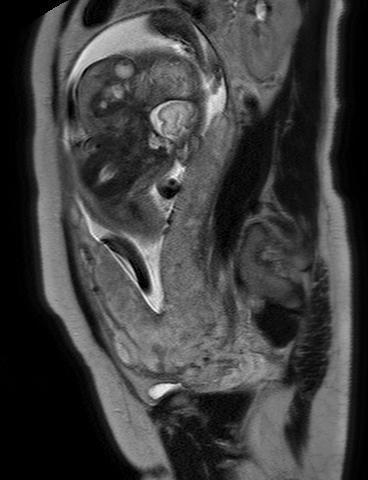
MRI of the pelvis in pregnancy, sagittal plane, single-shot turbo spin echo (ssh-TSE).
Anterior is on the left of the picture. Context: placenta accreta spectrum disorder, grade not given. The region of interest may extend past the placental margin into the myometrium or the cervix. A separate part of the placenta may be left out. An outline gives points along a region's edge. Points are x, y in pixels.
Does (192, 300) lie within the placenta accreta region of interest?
Yes.
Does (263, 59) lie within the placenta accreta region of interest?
No, it is outside.
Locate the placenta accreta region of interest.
Placenta accreta region of interest: outline 232,108 237,131 211,199 204,237 208,273 229,328 219,346 194,367 165,377 150,375 123,362 86,294 73,248 71,203 83,216 85,231 109,253 156,319 166,306 161,254 179,191 216,117.